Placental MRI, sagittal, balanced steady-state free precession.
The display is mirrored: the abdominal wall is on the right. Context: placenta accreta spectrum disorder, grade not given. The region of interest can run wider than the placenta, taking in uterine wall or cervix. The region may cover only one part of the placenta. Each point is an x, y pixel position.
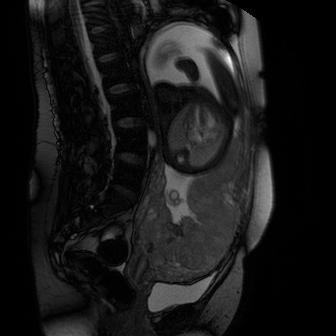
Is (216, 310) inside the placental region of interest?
No, it lies outside the region.
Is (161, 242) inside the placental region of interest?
Yes.
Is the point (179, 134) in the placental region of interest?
No, it is outside.